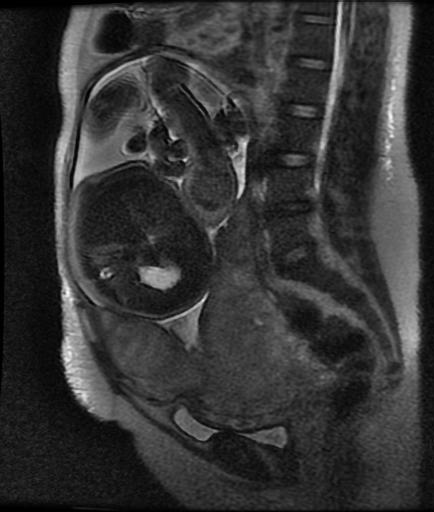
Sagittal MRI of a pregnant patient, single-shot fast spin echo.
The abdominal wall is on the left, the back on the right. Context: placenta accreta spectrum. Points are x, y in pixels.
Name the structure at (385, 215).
Subcutaneous fat.
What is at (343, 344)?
Rectum or sigmoid colon.
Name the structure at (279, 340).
Placenta.
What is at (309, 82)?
Maternal vertebral body.